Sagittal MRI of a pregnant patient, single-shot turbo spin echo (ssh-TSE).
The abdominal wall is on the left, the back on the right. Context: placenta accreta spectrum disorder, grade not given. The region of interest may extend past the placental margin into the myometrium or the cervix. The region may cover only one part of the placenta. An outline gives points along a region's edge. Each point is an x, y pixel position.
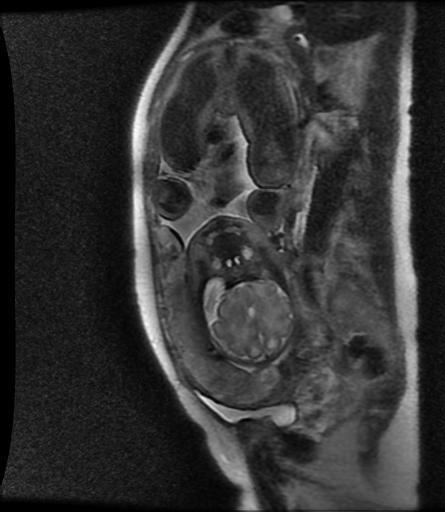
Measurements: The placenta accreta region of interest takes up about 6% of the picture's area.
Placenta accreta region of interest: outline (162, 226) (179, 236) (185, 293) (210, 345) (229, 363) (254, 371) (280, 363) (298, 321) (286, 267) (302, 281) (341, 347) (338, 386) (324, 405) (243, 407) (201, 392) (187, 378) (166, 319) (150, 238).